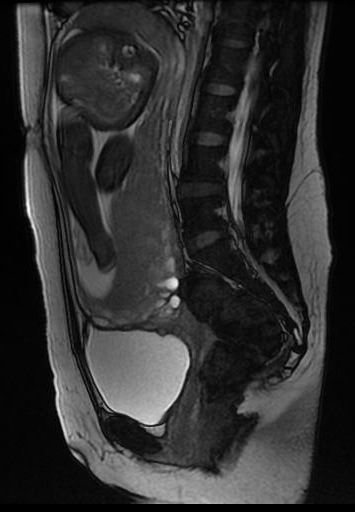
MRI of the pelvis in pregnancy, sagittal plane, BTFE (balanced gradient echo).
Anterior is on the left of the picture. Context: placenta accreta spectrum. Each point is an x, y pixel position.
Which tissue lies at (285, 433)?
Subcutaneous fat.
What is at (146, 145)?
Placenta.
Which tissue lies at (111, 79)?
Fetal brain.
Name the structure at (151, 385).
Maternal bladder.